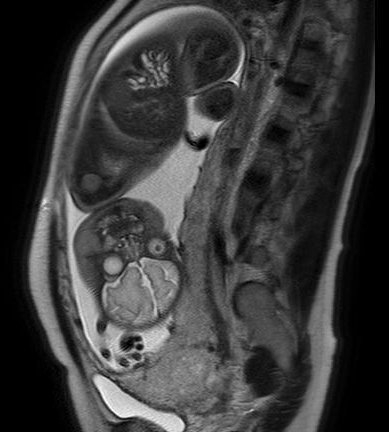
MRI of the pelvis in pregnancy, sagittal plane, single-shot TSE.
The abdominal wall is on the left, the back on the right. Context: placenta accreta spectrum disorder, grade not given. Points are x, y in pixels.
Maternal vertebral body: (257, 182).
Amniotic fluid: (167, 188).
Cervix: (216, 348).